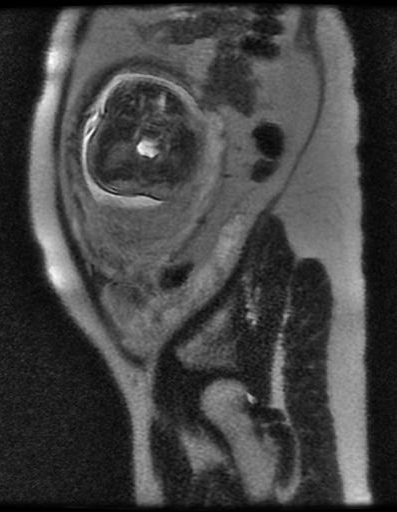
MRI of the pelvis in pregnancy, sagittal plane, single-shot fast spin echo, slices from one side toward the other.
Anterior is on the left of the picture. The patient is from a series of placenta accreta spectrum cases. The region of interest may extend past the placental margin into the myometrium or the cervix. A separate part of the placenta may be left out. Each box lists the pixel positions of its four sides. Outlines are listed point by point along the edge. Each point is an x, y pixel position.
Image 1: placental region of interest, box left=76, top=193, right=210, bottom=273.
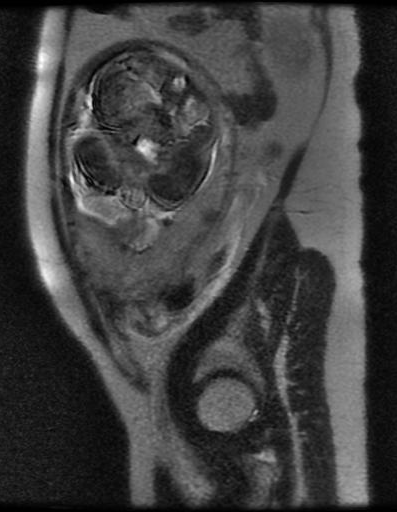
Image 2: region of interest, outline (227, 154) (229, 193) (217, 229) (177, 271) (162, 312) (136, 326) (103, 309) (69, 241) (62, 177) (82, 215) (105, 221) (120, 240) (138, 249) (148, 245) (165, 220) (195, 197).
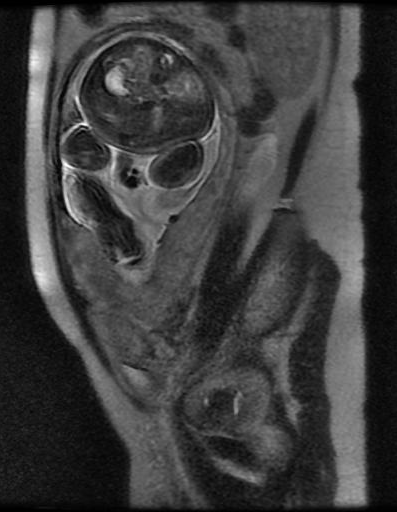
Image 3: region of interest, outline (230, 151) (225, 198) (187, 273) (192, 367) (172, 386) (161, 386) (116, 359) (73, 284) (57, 206) (88, 228) (127, 282) (144, 283) (166, 226).
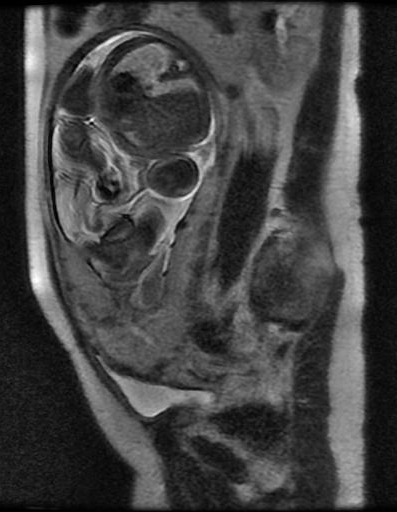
Image 4: region of interest, outline (214, 170) (221, 177) (194, 280) (189, 323) (193, 339) (218, 354) (227, 374) (215, 388) (199, 391) (169, 387) (108, 368) (84, 335) (61, 287) (54, 216) (96, 273) (120, 297) (136, 307) (150, 308) (164, 296) (180, 223).
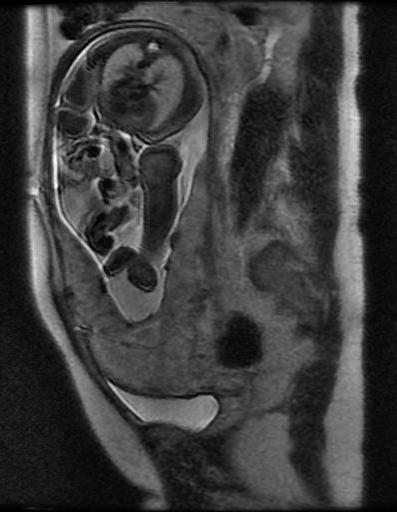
Image 5: region of interest, outline (207, 156) (218, 350) (225, 373) (250, 374) (238, 400) (212, 392) (189, 397) (127, 392) (107, 376) (86, 345) (62, 277) (54, 217) (92, 256) (117, 314) (131, 324) (143, 324) (164, 303) (168, 260) (184, 207).
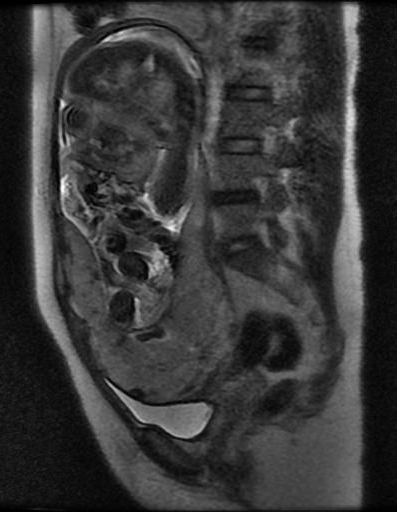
Image 6: region of interest, outline (201, 153) (211, 232) (236, 329) (232, 360) (265, 382) (261, 399) (240, 413) (200, 401) (133, 399) (97, 364) (65, 291) (61, 215) (89, 245) (92, 276) (115, 321) (132, 330) (157, 324) (171, 301) (173, 261) (197, 195).
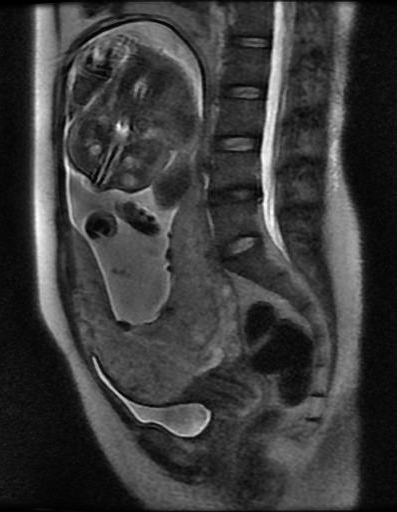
Image 7: region of interest, outline (203, 182) (204, 209) (218, 263) (236, 299) (242, 356) (266, 383) (264, 404) (245, 419) (226, 421) (195, 402) (157, 407) (125, 395) (89, 347) (70, 296) (68, 234) (73, 228) (93, 251) (105, 297) (119, 325) (135, 328) (159, 320) (171, 295) (172, 269) (165, 253) (171, 228) (191, 191).
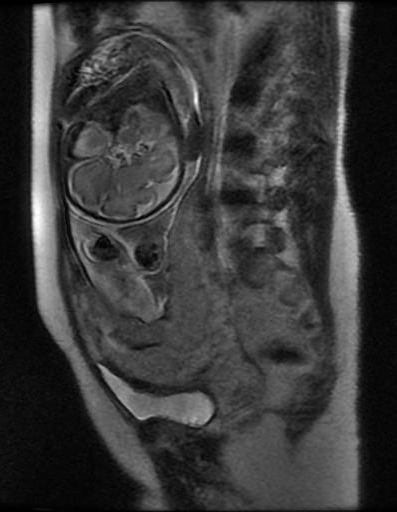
Image 8: region of interest, outline (201, 179) (240, 351) (263, 374) (257, 400) (224, 411) (204, 391) (157, 397) (131, 389) (93, 356) (65, 280) (62, 207) (78, 263) (104, 300) (147, 323) (162, 320) (168, 313) (164, 261) (172, 226) (183, 198).
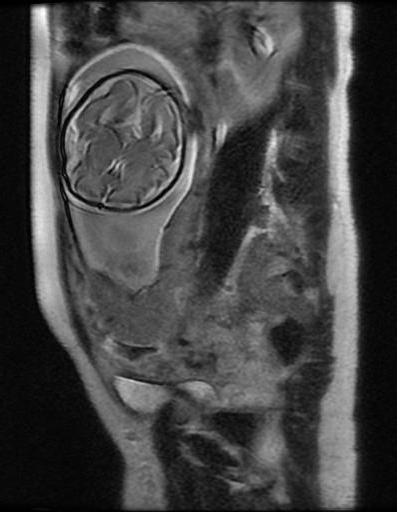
Image 9: region of interest, outline (201, 181) (206, 181) (205, 211) (195, 243) (193, 290) (200, 311) (226, 324) (227, 358) (217, 363) (167, 366) (108, 353) (96, 340) (68, 230) (72, 245) (92, 269) (126, 292) (142, 289) (154, 279) (162, 260) (164, 228).
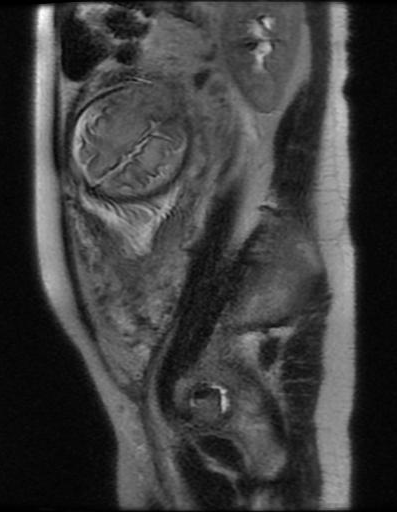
Image 10: region of interest, outline (198, 177) (192, 264) (183, 293) (154, 346) (145, 351) (125, 349) (105, 328) (85, 294) (74, 219) (64, 192) (145, 257) (151, 253) (162, 224) (183, 198) (186, 179).
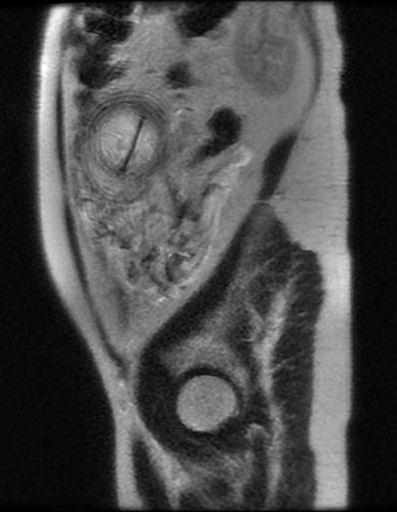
Image 11: region of interest, outline (242, 141) (216, 183) (204, 253) (190, 274) (160, 294) (117, 282) (80, 214) (76, 175) (115, 203) (156, 181) (179, 142) (179, 155) (197, 168).